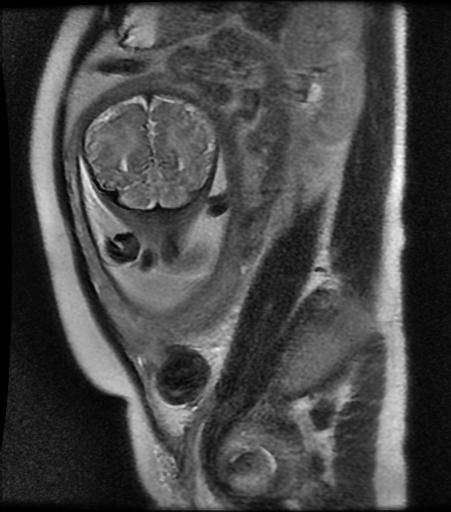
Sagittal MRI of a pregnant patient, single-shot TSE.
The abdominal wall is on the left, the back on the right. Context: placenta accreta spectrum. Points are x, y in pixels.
Position of the fetal brain: (106, 165).
Position of the iliopsoas muscle: (284, 269).
Position of the myometrium: (195, 316) and (123, 317).
Position of the gluteal muscle: (330, 317).
Position of the maternal bowel: (183, 372).